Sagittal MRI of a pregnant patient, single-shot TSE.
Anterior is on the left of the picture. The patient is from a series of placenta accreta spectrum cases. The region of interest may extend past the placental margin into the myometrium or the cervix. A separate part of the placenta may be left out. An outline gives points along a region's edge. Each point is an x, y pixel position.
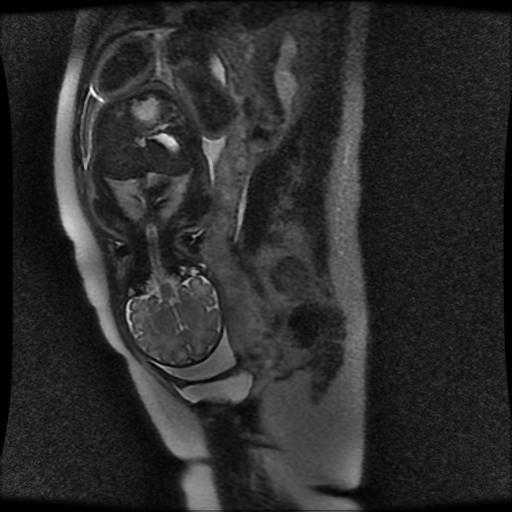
Measurements: The placenta accreta region of interest takes up about 3% of the picture's area. It is at most about 15% as thick as it is long.
Placenta accreta region of interest: outline (243, 100) (245, 169) (235, 208) (235, 233) (230, 243) (274, 319) (268, 333) (273, 342) (272, 360) (253, 369) (232, 349) (225, 285) (202, 251) (219, 203) (215, 167) (238, 120).